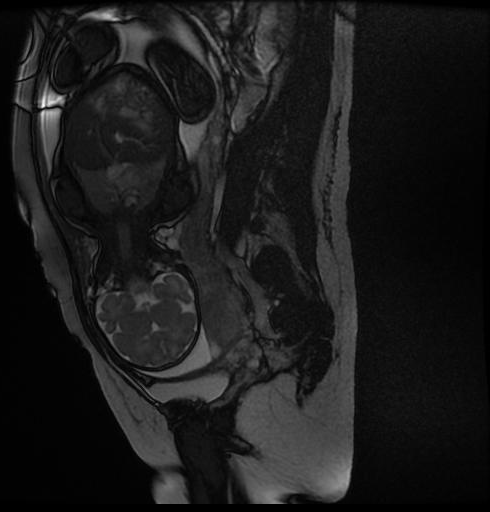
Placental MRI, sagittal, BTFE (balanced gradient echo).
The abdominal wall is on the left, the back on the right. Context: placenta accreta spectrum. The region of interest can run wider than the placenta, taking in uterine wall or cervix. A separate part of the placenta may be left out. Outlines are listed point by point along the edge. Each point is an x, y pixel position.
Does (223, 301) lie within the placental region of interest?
Yes, it is inside.
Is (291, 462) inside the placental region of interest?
No, it is outside.
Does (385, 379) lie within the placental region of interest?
No, it is outside.
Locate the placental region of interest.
Placental region of interest: outline 217,119 224,134 224,144 211,195 212,248 249,303 251,338 261,351 258,369 245,374 219,370 212,356 203,322 199,278 181,239 185,220 193,213 203,193 201,149.